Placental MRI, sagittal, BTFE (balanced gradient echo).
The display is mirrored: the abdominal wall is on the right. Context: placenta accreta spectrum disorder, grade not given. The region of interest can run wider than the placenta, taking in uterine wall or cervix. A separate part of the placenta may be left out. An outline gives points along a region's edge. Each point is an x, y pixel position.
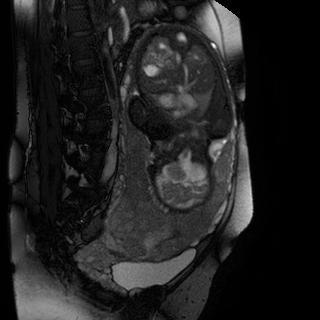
The placenta accreta region of interest fills about 9% of the picture.
{"placenta accreta region of interest": "outline 121,116 118,164 98,246 114,259 165,259 196,245 218,223 231,186 233,139 218,161 215,191 206,203 183,214 170,213 154,200 146,180 145,137"}